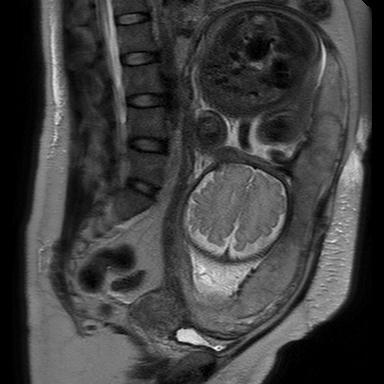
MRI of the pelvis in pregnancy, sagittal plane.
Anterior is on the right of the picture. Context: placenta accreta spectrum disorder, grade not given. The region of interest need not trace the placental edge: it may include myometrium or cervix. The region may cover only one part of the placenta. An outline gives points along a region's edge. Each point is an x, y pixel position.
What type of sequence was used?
Single-shot turbo spin echo.
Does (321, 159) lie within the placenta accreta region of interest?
Yes.
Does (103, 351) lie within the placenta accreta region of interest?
No, it lies outside the region.
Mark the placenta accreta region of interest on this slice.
Placenta accreta region of interest: outline (330, 43) (310, 139) (296, 159) (290, 228) (250, 272) (243, 296) (220, 310) (205, 304) (193, 287) (185, 249) (170, 228) (164, 233) (167, 274) (162, 289) (140, 296) (130, 307) (143, 331) (163, 338) (185, 323) (214, 337) (239, 336) (275, 313) (299, 285) (344, 142) (347, 85) (341, 58).